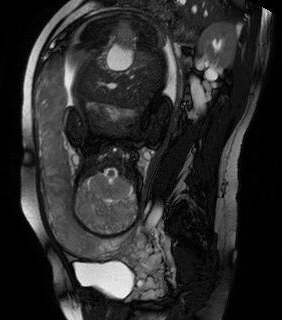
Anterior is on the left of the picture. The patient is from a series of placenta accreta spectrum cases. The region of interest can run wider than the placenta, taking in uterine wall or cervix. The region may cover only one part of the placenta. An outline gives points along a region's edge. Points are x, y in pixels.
MRI of the pelvis in pregnancy, sagittal plane, balanced turbo field echo.
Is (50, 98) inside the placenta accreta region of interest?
Yes.
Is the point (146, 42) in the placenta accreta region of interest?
No, it lies outside the region.
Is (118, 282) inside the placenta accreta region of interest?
No, it is outside.
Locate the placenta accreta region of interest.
Placenta accreta region of interest: outline 60,67 63,67 61,81 66,93 60,133 68,168 70,211 82,230 99,239 117,238 137,226 116,255 103,261 65,251 56,242 46,222 40,188 34,95 35,84 42,75.